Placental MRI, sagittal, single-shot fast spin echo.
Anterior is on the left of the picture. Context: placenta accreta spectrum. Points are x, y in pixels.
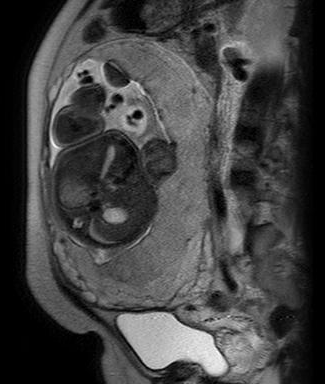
Position of the maternal bowel: (128, 23) and (204, 53).
Position of the placenta: (176, 75) and (134, 269).
Position of the maternal bladder: (197, 346).